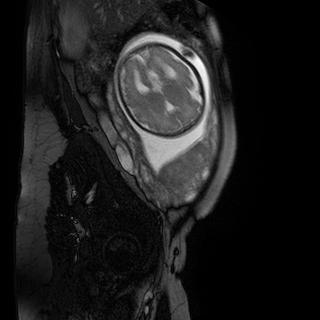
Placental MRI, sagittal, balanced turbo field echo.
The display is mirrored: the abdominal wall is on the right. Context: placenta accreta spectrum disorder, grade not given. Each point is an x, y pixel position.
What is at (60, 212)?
Gluteal muscle.
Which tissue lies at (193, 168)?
Placenta.
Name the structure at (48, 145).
Subcutaneous fat.
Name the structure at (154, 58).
Fetal brain.
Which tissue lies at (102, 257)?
Femoral head.